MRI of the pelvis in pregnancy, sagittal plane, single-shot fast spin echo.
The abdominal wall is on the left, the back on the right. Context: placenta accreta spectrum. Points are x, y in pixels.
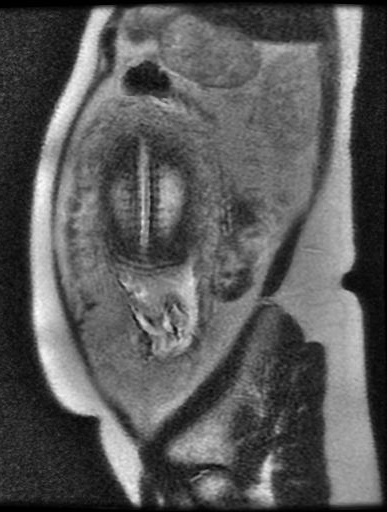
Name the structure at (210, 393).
Iliopsoas muscle.
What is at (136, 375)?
Placenta.
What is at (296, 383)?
Gluteal muscle.